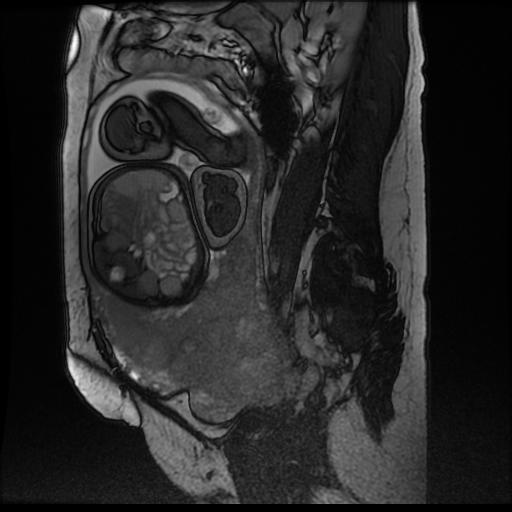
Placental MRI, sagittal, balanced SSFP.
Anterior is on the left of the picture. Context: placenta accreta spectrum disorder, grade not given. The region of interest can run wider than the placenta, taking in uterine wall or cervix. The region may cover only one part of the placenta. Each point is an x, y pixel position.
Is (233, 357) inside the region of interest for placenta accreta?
Yes, it lies within the region.
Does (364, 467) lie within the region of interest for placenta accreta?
No, it lies outside the region.